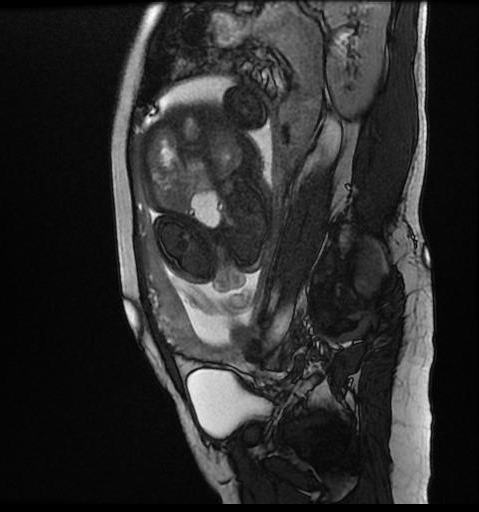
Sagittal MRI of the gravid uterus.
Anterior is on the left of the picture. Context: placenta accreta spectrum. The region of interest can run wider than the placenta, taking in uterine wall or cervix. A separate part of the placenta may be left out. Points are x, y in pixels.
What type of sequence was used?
Balanced steady-state free precession.
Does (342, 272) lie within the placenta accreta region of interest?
No, it is outside.
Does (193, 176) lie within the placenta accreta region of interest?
No, it is outside.
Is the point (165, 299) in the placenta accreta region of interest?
Yes, it lies within the region.